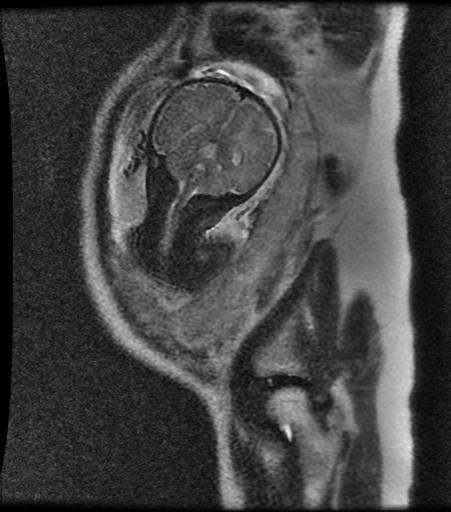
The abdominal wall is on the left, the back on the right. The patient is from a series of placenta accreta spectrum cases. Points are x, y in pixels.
Sagittal MRI of the gravid uterus, single-shot fast spin echo.
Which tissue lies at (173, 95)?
Fetal brain.
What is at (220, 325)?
Placenta.
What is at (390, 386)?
Subcutaneous fat.
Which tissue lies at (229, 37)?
Maternal bowel.